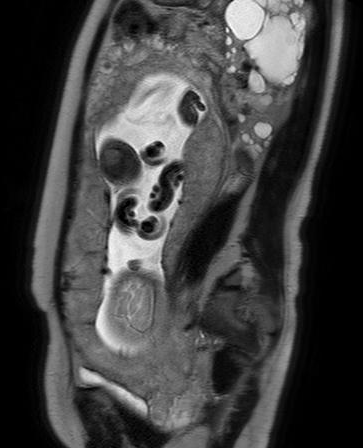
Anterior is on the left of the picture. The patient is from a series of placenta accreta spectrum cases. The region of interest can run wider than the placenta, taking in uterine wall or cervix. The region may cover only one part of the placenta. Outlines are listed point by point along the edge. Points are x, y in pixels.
Placental MRI, sagittal, single-shot turbo spin echo (ssh-TSE).
Placenta accreta region of interest: outline 86,130 93,136 94,159 107,203 94,318 98,337 108,351 120,357 141,359 178,328 190,341 188,382 195,392 205,395 200,411 188,424 171,426 153,412 142,394 134,395 95,371 81,353 70,328 62,301 60,268 78,186 78,151.
- The region takes up about 7% of the picture's area.